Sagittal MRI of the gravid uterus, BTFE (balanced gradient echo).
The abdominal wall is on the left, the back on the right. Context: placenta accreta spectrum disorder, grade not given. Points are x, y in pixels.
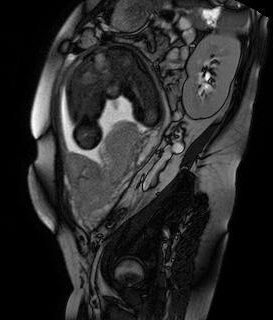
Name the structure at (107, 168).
Placenta.
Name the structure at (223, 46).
Maternal kidney.
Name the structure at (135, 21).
Maternal bowel.
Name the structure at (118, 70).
Fetal limb.
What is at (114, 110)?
Amniotic fluid.